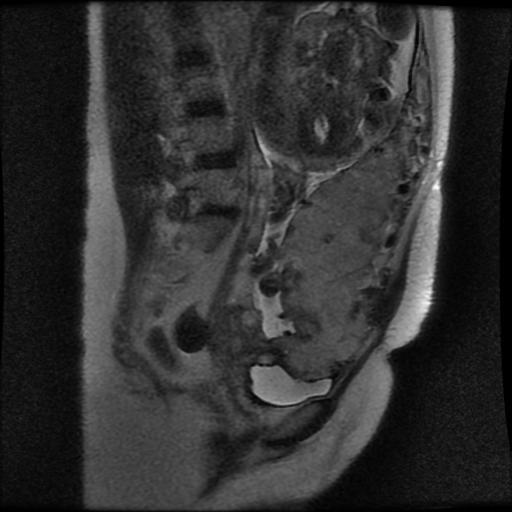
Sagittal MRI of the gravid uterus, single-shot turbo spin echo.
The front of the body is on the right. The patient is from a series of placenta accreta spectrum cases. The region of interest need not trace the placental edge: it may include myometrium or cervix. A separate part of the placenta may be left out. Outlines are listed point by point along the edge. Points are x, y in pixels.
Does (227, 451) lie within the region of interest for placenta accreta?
No.
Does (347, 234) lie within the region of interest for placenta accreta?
Yes.
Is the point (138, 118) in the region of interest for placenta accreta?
No.
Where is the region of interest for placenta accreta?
Region of interest for placenta accreta: outline (395, 127) (357, 163) (322, 183) (296, 214) (282, 278) (296, 332) (273, 338) (248, 282) (268, 195) (265, 162) (250, 131) (247, 206) (211, 318) (214, 356) (230, 373) (257, 364) (311, 380) (328, 374) (359, 343) (369, 295) (416, 179) (408, 143).